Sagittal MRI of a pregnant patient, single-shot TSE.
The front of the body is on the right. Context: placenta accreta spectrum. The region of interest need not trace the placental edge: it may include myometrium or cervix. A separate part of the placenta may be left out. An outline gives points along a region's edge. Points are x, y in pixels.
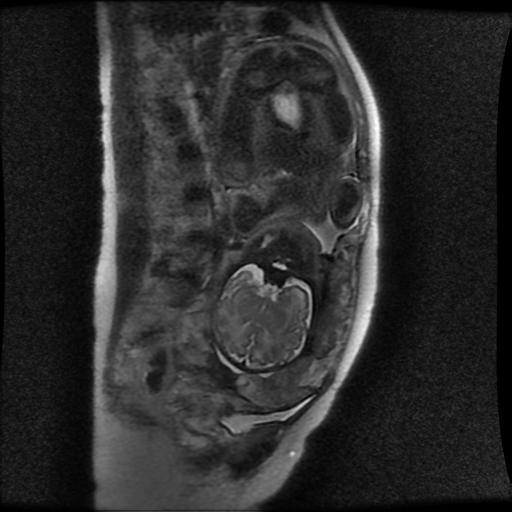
Position of the region of interest for placenta accreta: outline 360,226 334,245 322,314 314,339 300,358 268,376 243,375 239,378 225,368 210,349 210,316 218,270 186,304 173,325 176,359 168,396 172,407 191,417 212,412 274,411 295,407 320,386 332,370 351,317 357,283.
Measurements: The region takes up about 5% of the picture's area.